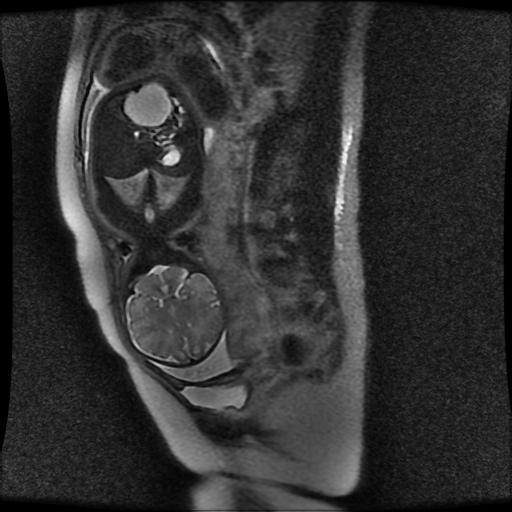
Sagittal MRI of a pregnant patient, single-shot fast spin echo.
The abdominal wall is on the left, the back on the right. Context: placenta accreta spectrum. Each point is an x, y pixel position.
Position of the paraspinal muscle: (330, 34), (317, 110) and (317, 160).
Position of the fetal trunk: (112, 133).
Position of the placenta: (217, 251).